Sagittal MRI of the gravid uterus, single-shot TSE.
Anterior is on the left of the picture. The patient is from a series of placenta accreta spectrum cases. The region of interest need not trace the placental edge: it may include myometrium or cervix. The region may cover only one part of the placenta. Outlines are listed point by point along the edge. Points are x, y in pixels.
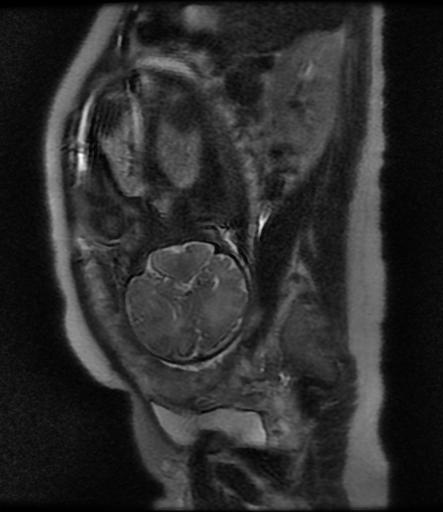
Region of interest for placenta accreta: outline 92,256 107,272 121,327 157,363 174,371 206,371 225,362 242,344 253,367 240,393 228,404 201,411 181,411 148,400 107,345 90,307 79,263.
The region is at most about 20% as thick as it is long.